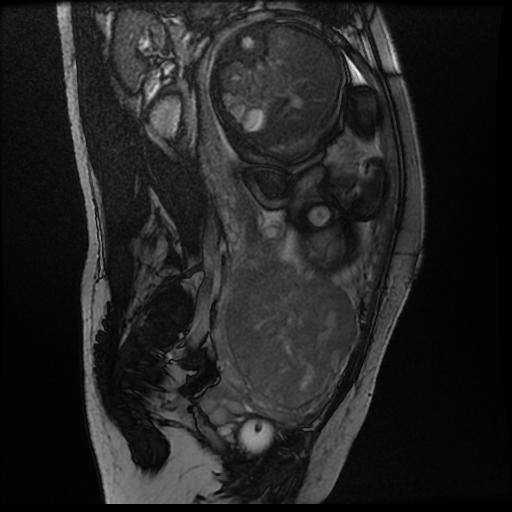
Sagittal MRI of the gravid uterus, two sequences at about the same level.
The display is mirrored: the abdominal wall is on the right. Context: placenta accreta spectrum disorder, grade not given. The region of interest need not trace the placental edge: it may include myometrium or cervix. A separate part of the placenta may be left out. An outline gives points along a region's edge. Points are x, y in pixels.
Image 1, BTFE (balanced gradient echo): placenta accreta region of interest, outline 228,186 215,186 222,280 211,327 220,378 199,396 217,422 262,416 298,425 316,417 333,394 357,342 360,318 339,286 283,263 255,231 251,199.
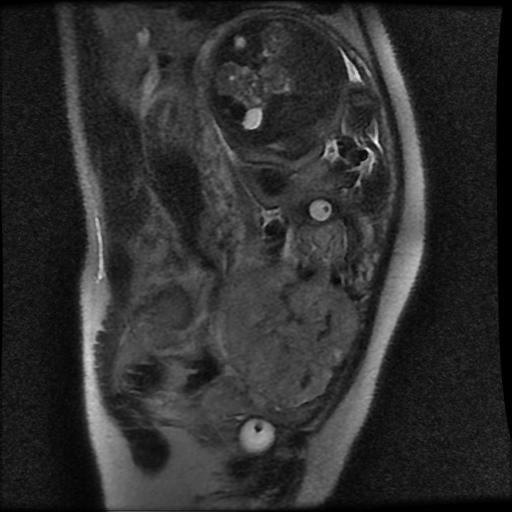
Image 2, single-shot turbo spin echo: region of interest, outline 213,143 203,150 204,186 220,231 212,333 228,368 228,377 211,390 215,419 246,415 288,426 314,417 328,396 360,337 359,308 332,280 310,275 292,281 285,257 266,258 259,216.